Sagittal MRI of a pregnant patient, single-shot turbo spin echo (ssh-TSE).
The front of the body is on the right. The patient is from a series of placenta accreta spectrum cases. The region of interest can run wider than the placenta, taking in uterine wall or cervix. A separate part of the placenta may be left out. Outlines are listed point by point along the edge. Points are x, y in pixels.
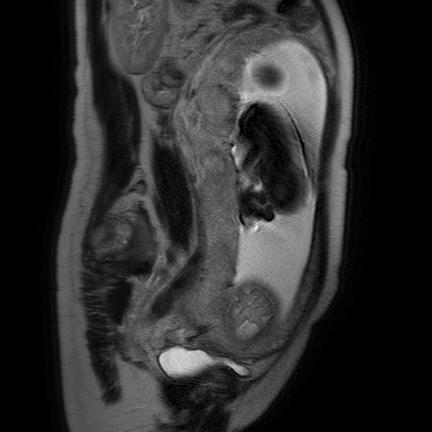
The placental region of interest takes up about 8% of the picture's area.
Placental region of interest: outline (268, 24) (244, 24) (223, 33) (194, 64) (176, 102) (176, 133) (200, 229) (200, 261) (174, 310) (201, 344) (222, 353) (235, 351) (224, 326) (236, 243) (236, 184) (226, 136) (239, 99) (238, 64) (255, 45) (283, 33).